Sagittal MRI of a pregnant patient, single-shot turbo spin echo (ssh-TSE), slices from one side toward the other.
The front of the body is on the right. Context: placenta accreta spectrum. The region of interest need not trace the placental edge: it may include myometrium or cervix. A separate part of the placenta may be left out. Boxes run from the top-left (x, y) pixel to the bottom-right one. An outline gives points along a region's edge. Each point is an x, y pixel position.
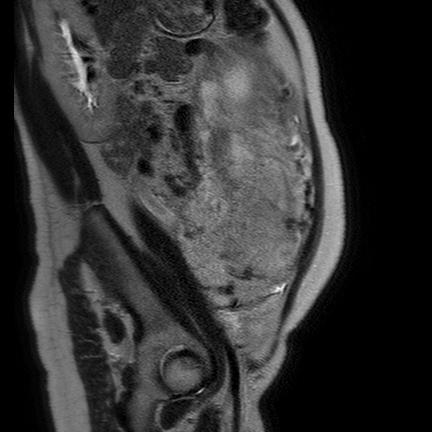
Image 1: region of interest for placenta accreta, box (177, 150) to (315, 304).
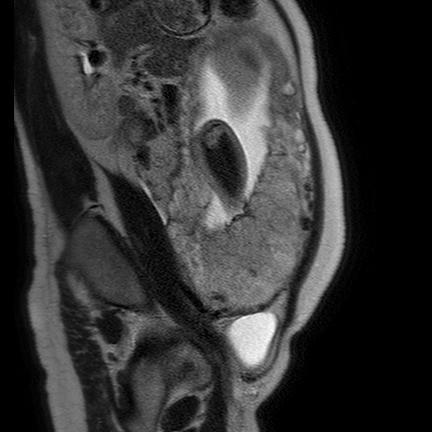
Image 2: region of interest, outline 281,135 247,213 209,233 170,220 193,292 223,313 254,312 272,301 289,281 304,246 314,205 311,177.
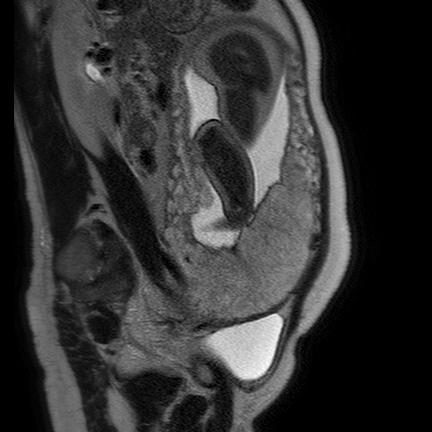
Image 3: region of interest, outline 313,143 288,149 280,167 283,182 265,193 235,251 200,247 187,217 168,213 162,241 196,319 244,320 273,312 298,286 318,253 327,205 323,154.
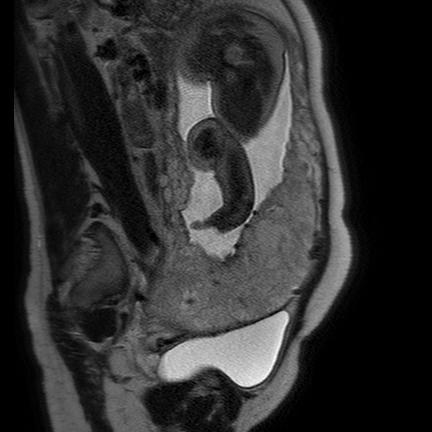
Image 4: region of interest, outline 293,138 283,158 281,182 242,229 233,259 218,264 206,250 194,250 172,210 144,305 157,324 201,335 250,325 285,304 314,271 322,208 319,165.
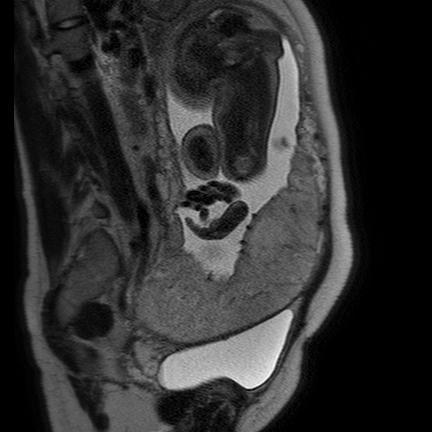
Image 5: region of interest, outline 303,147 292,167 292,187 260,212 226,283 202,277 195,260 183,251 179,213 170,212 133,302 135,314 159,337 186,343 219,339 279,313 302,294 324,252 329,182 329,174.
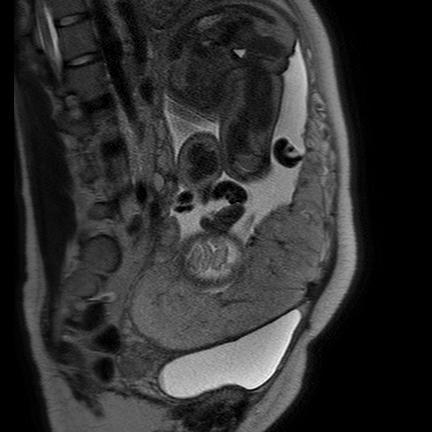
Image 6: region of interest, outline 310,156 290,204 263,222 226,291 199,296 180,284 173,265 177,220 164,216 126,302 133,332 163,351 218,344 255,330 314,292 329,256 332,207 325,175.
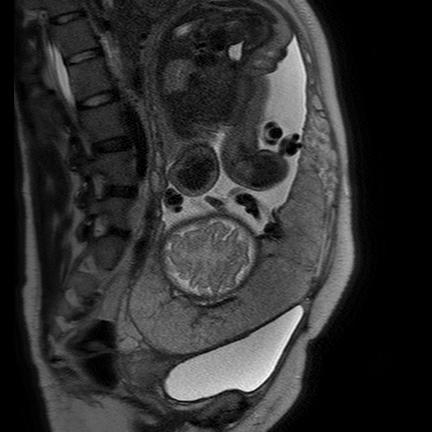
Image 7: region of interest, outline 308,153 280,214 285,233 264,242 255,273 237,296 222,304 194,310 173,296 159,276 159,219 127,310 139,334 161,357 206,351 235,338 292,307 313,287 327,259 335,207 332,183.
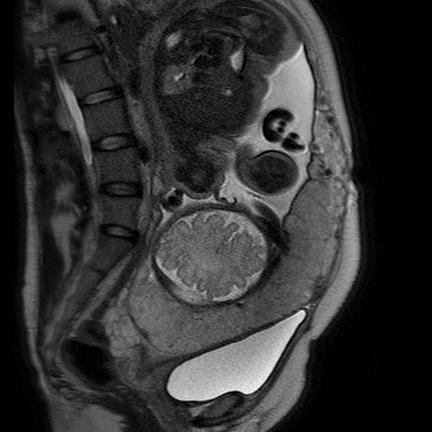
Image 8: region of interest, outline 314,147 309,180 294,196 282,229 283,257 249,302 210,311 177,302 151,275 149,244 124,295 102,319 109,352 127,352 118,369 128,382 154,384 174,363 255,332 324,288 341,237 341,200.
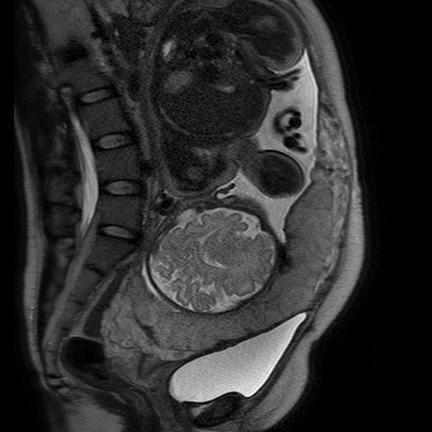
Image 9: region of interest, outline 321,165 288,218 289,269 258,302 241,311 220,318 166,314 141,281 138,261 108,306 103,326 108,357 124,377 153,390 181,362 270,328 317,300 333,278 348,208 337,179.
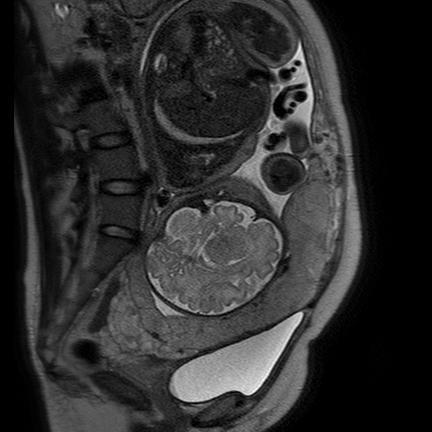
Image 10: region of interest, outline 318,173 290,196 283,215 287,269 247,309 208,320 162,319 144,280 143,244 129,261 104,334 104,353 112,366 139,384 158,383 187,359 254,335 313,304 326,285 342,212 340,192.
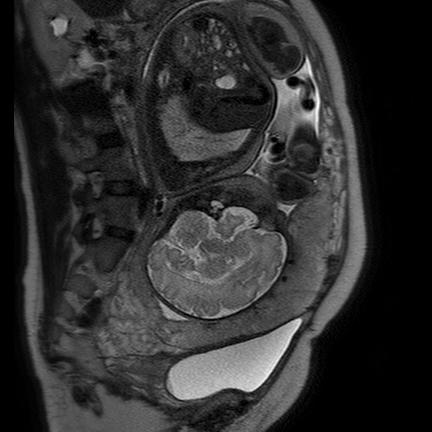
Image 11: region of interest, outline 327,169 318,191 290,219 294,252 286,276 266,301 239,316 163,323 142,275 151,224 113,288 100,326 100,353 141,356 223,345 262,335 309,310 329,284 342,246 346,212.
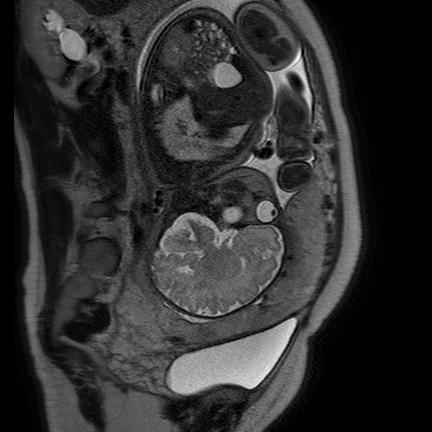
Image 12: region of interest, outline 315,160 312,181 286,207 291,254 281,281 261,305 210,323 183,322 153,294 142,259 135,257 116,305 118,326 127,340 145,351 213,344 246,337 306,306 323,287 337,226 336,188.